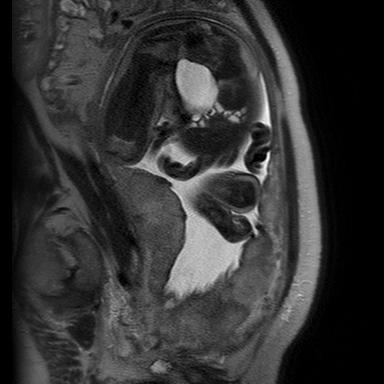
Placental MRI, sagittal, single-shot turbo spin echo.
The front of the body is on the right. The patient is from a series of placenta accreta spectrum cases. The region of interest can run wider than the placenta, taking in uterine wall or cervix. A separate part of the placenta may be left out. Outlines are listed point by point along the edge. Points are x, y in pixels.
The region of interest for placenta accreta fills about 11% of the picture. It spans about 50% of the picture's height.
Region of interest for placenta accreta: outline 115,166 105,169 130,216 139,251 134,291 137,321 153,343 175,355 210,354 236,346 278,300 289,273 286,199 279,183 268,180 262,191 266,231 250,242 233,281 164,313 163,283 184,232 182,209 160,180.